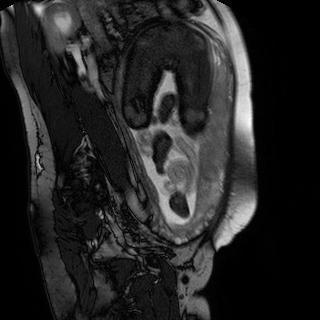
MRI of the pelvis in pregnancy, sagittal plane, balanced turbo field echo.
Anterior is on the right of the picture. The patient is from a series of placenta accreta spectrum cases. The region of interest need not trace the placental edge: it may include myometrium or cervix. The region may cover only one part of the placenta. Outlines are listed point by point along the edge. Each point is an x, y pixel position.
From top to bottom the region of interest for placenta accreta covers roughly 60% of the picture.
{"region of interest for placenta accreta": "outline 218,41 216,42 222,58 210,106 209,123 201,141 198,199 188,224 171,225 178,238 196,238 211,222 225,191 233,76 226,46"}